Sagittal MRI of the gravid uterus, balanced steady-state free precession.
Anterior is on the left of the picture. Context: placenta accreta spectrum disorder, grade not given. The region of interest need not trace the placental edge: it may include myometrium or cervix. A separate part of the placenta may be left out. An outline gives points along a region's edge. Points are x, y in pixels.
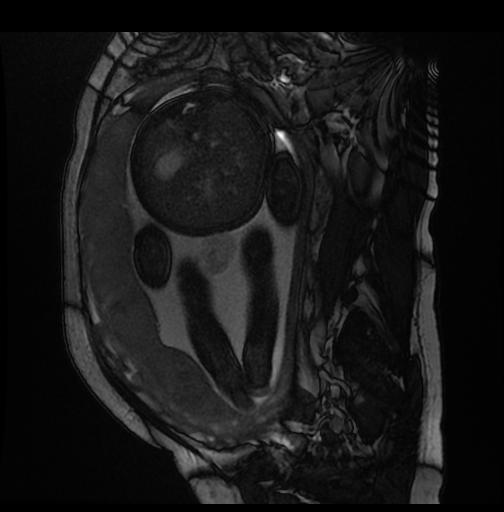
Measurements: At its thickest the region of interest for placenta accreta measures about 20% of its long extent. It fills about 8% of the picture.
Position of the region of interest for placenta accreta: outline (129, 108) (144, 117) (129, 142) (124, 177) (132, 264) (158, 341) (185, 354) (233, 407) (279, 413) (226, 448) (183, 434) (140, 401) (106, 361) (86, 313) (77, 223) (81, 179) (95, 134) (115, 112).